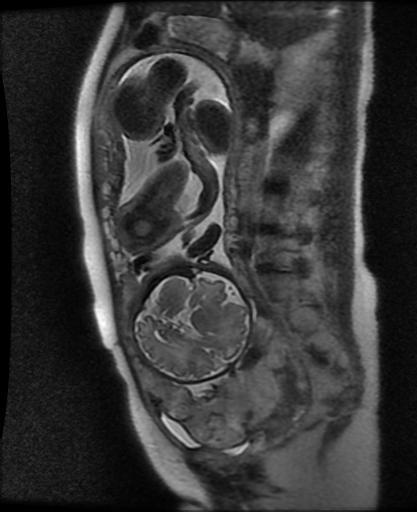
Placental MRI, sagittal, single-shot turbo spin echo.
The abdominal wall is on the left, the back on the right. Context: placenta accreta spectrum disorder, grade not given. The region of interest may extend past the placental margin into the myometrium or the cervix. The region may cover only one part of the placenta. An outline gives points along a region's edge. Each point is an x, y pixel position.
- From top to bottom the region of interest for placenta accreta covers roughly 35% of the picture.
- It fills about 6% of the picture.
Position of the region of interest for placenta accreta: outline 234,258 275,312 293,344 307,384 300,421 282,438 251,439 230,448 216,448 193,438 176,420 159,411 130,361 120,322 127,271 135,278 126,311 138,357 170,383 183,387 191,398 214,396 236,373 254,341 256,307 238,282.